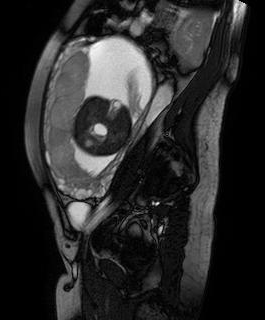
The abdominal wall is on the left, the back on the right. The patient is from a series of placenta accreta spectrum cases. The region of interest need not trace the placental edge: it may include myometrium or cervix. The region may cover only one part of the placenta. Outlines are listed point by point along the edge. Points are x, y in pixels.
MRI of the pelvis in pregnancy, sagittal plane, balanced steady-state free precession.
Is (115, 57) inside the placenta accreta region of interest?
No, it is outside.
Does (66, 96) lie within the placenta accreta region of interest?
Yes.
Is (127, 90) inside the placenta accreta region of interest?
No.
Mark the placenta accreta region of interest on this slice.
Placenta accreta region of interest: outline (80, 51) (87, 62) (83, 93) (68, 135) (73, 163) (88, 175) (97, 175) (113, 162) (116, 165) (101, 194) (83, 200) (56, 186) (42, 156) (42, 114) (49, 81) (59, 62).